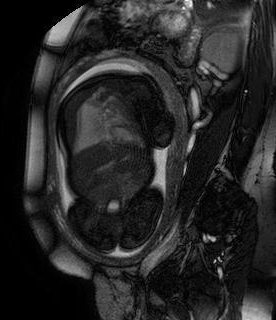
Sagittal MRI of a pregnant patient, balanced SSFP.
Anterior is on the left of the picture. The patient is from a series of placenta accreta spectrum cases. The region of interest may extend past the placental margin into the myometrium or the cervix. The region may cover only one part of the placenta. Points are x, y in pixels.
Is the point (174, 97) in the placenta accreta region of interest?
Yes.
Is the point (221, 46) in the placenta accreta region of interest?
No.